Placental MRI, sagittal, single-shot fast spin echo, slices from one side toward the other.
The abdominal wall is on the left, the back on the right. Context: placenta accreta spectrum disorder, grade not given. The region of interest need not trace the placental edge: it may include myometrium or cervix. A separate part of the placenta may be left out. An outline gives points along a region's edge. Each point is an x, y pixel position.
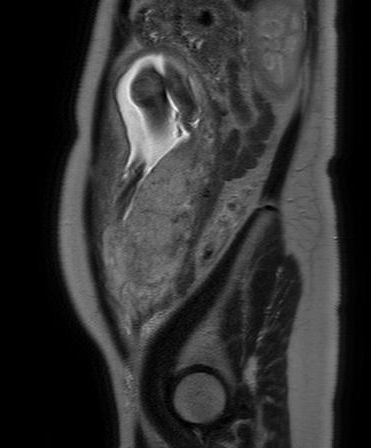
Image 1: placenta accreta region of interest, outline 199,135 214,135 215,172 176,287 159,312 130,320 104,285 99,242 107,227 122,229 158,161.
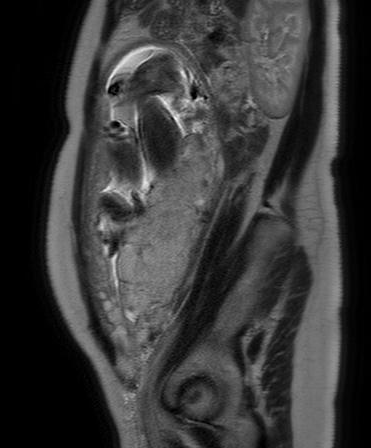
Image 2: region of interest, outline 190,134 220,141 224,178 178,307 148,354 138,356 114,340 127,318 119,256 132,225 147,211 153,186 175,170 183,138.
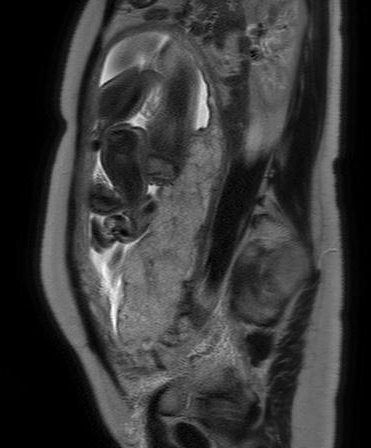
Image 3: region of interest, outline 201,131 224,134 224,168 188,318 175,353 150,360 129,356 118,332 127,259 149,232 159,198 182,177 192,137.
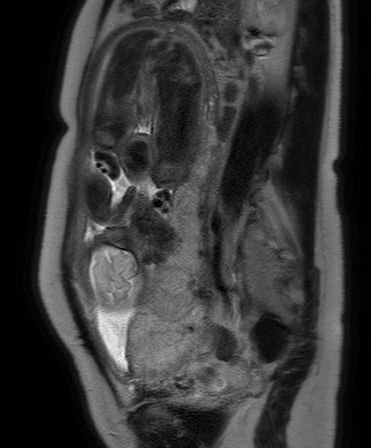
Image 4: region of interest, outline 208,112 213,114 213,152 205,188 205,342 194,374 164,387 145,385 131,373 128,343 156,270 179,249 172,203 197,167 198,139.
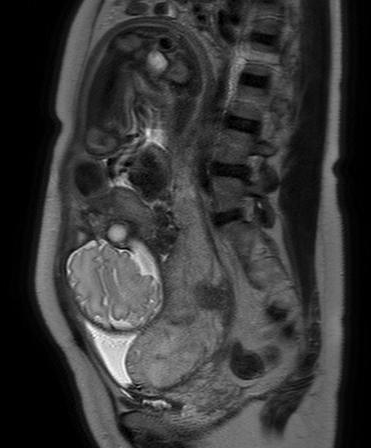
Image 5: region of interest, outline 193,137 196,201 224,275 231,313 222,346 192,377 160,392 137,388 125,357 168,306 166,265 177,249 179,231 172,189.
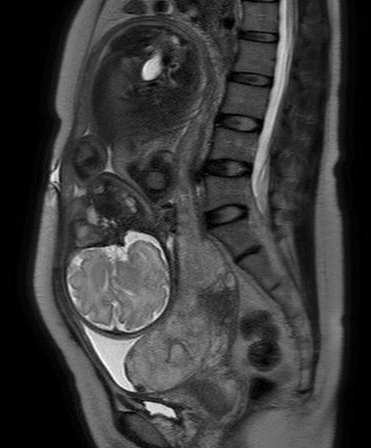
Image 6: region of interest, outline 196,124 200,128 191,153 189,183 200,232 226,259 234,276 236,297 226,365 235,374 239,396 226,422 205,418 165,395 145,392 126,376 125,370 129,351 169,317 178,293 179,153 183,138.
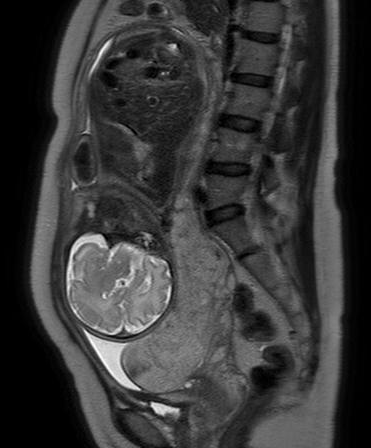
Image 7: region of interest, outline 203,124 209,128 194,199 200,228 224,251 232,270 230,364 245,385 241,406 225,425 212,423 194,403 167,400 139,385 122,368 127,347 159,331 182,293 172,211.
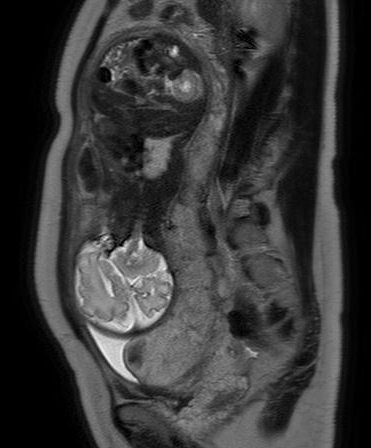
Image 8: region of interest, outline 216,76 222,87 225,111 201,208 201,225 222,318 205,363 191,380 148,387 127,367 125,347 130,340 155,332 171,321 180,304 182,282 172,262 166,229 173,206 185,187 187,152 206,113.
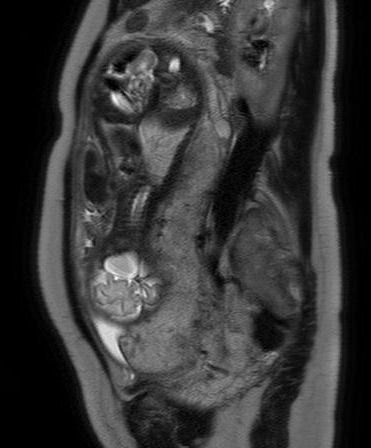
Image 9: region of interest, outline 212,78 226,101 230,127 202,247 220,301 218,349 195,379 156,377 129,364 119,342 129,327 151,321 168,303 173,283 161,260 161,232 203,121.
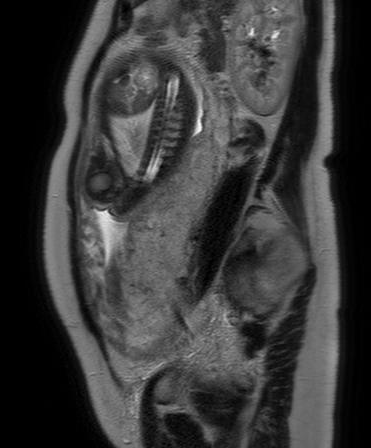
Image 10: region of interest, outline 216,82 227,101 224,169 192,255 183,341 152,359 135,358 107,339 90,306 134,221 174,184 192,144 205,132.
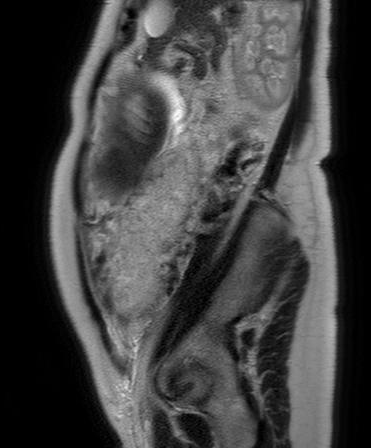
Image 11: region of interest, outline 214,117 214,169 176,279 156,309 120,316 97,288 89,260 156,164.